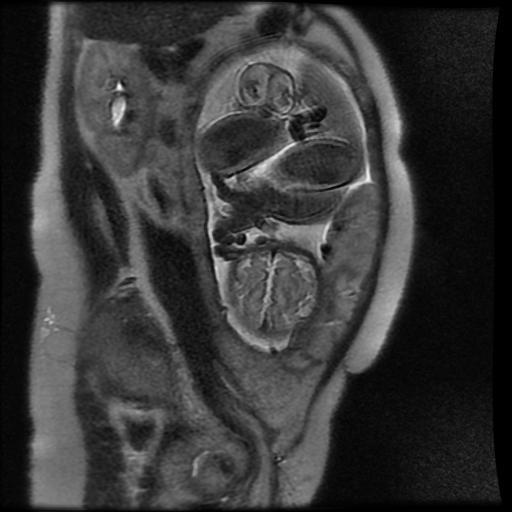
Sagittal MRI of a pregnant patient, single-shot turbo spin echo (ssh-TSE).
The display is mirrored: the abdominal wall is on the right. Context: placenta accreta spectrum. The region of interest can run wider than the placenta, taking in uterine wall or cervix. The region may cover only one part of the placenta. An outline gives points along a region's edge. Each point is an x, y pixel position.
- The region of interest for placenta accreta takes up about 5% of the picture's area.
Region of interest for placenta accreta: outline (185, 149) (191, 222) (214, 335) (259, 414) (287, 421) (303, 410) (321, 361) (339, 340) (363, 284) (378, 214) (376, 186) (362, 187) (336, 209) (329, 226) (316, 310) (287, 352) (268, 356) (244, 345) (217, 312) (206, 253) (205, 206).